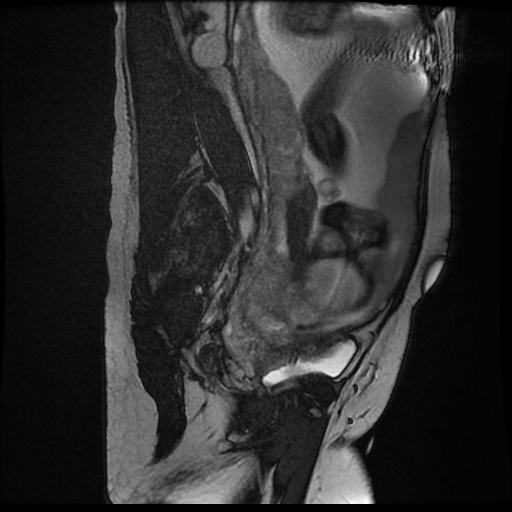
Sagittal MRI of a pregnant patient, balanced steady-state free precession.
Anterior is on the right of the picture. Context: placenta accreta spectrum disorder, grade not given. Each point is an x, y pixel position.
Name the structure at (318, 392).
Pubic bone.
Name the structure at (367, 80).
Amniotic fluid.
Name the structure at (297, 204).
Placenta.
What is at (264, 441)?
Hip or thigh muscle.